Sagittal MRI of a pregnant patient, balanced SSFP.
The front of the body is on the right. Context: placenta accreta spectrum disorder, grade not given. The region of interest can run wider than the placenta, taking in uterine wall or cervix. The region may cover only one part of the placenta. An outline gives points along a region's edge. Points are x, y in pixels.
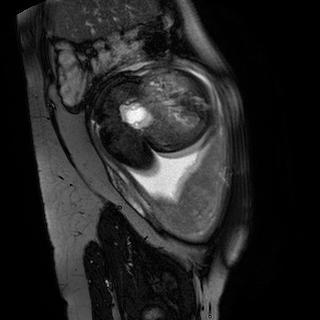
From top to bottom the placental region of interest covers roughly 35% of the picture.
Position of the placental region of interest: outline 224,133 190,177 178,202 151,198 153,215 171,236 192,244 209,236 226,186 229,135.